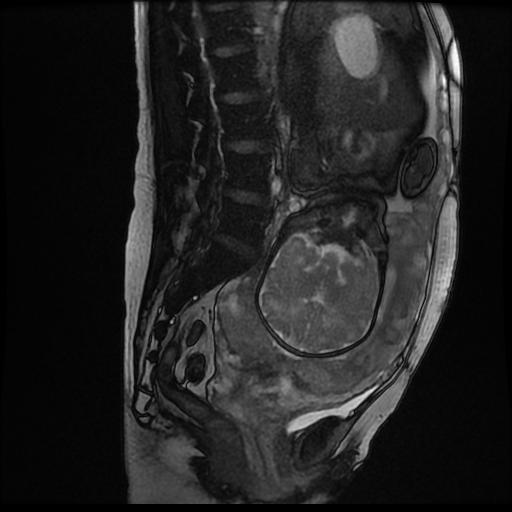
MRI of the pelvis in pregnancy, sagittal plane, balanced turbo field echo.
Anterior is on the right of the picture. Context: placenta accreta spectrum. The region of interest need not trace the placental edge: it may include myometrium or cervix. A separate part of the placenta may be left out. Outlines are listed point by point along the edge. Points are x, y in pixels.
{"placenta accreta region of interest": "outline 440,170 409,211 390,215 394,263 377,331 347,356 325,362 286,355 252,304 277,233 278,210 262,255 213,299 210,394 216,405 238,420 274,425 307,410 337,407 395,370 424,303"}
The region takes up about 8% of the picture's area.